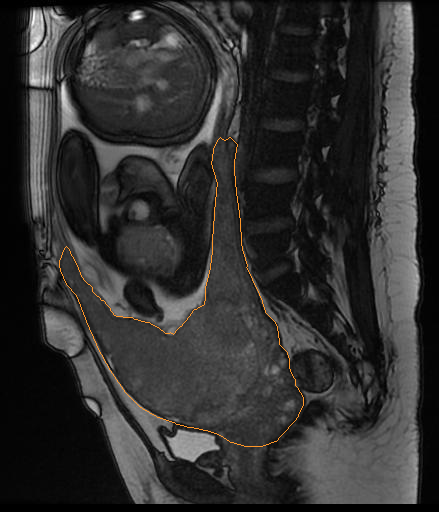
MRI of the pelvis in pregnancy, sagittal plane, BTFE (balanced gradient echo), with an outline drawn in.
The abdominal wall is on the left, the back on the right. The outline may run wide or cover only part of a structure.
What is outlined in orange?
The placenta accreta region of interest. From top to bottom the region covers roughly 60% of the picture.